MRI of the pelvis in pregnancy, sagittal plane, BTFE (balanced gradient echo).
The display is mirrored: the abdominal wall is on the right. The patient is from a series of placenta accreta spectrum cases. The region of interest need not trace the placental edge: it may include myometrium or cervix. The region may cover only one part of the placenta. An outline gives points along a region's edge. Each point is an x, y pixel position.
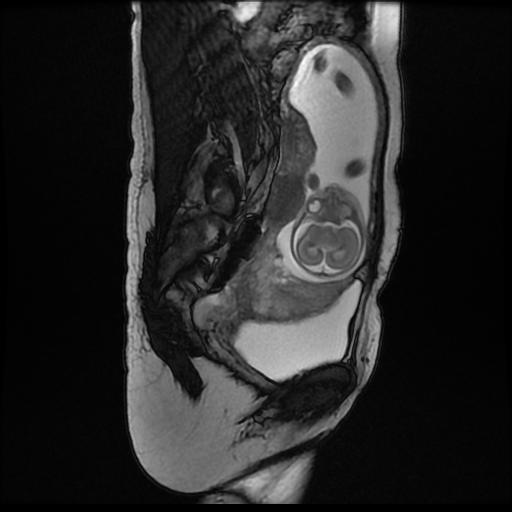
- The placental region of interest takes up about 2% of the picture's area.
- It spans about 20% of the picture's height.
Position of the placental region of interest: outline 275,227 265,227 256,242 241,286 240,308 257,320 282,322 334,306 351,283 347,279 297,279 274,248.